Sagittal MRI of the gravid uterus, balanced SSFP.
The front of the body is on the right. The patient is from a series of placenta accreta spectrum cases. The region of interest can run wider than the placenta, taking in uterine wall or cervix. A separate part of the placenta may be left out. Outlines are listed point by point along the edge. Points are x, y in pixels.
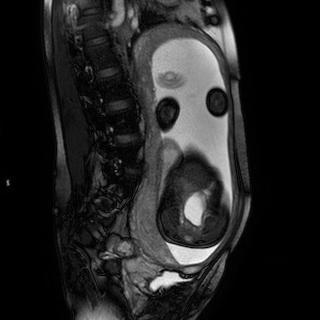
- The region of interest for placenta accreta fills about 6% of the picture.
- It is at most about 10% as thick as it is long.
Region of interest for placenta accreta: outline 176,22 168,22 143,32 132,45 130,66 145,117 143,172 129,214 133,245 148,263 167,268 180,266 165,247 153,218 155,193 161,171 161,141 154,117 149,61 154,48 162,39 191,36 202,39 221,62 218,48 211,38 185,23.